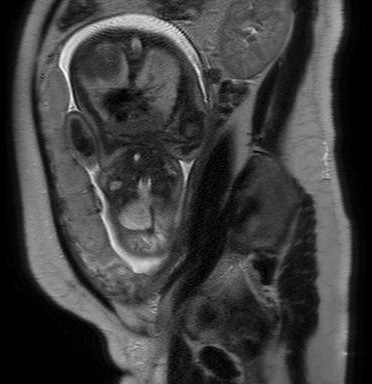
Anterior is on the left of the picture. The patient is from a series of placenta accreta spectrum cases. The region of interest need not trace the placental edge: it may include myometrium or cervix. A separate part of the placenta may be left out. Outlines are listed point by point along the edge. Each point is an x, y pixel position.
Sagittal MRI of a pregnant patient, single-shot turbo spin echo.
The region of interest for placenta accreta spans about 65% of the picture's height.
Position of the region of interest for placenta accreta: outline (53, 52) (57, 55) (68, 91) (63, 138) (70, 159) (83, 171) (109, 249) (125, 267) (145, 276) (147, 288) (144, 296) (118, 298) (113, 295) (89, 271) (66, 232) (39, 114) (39, 84) (46, 61).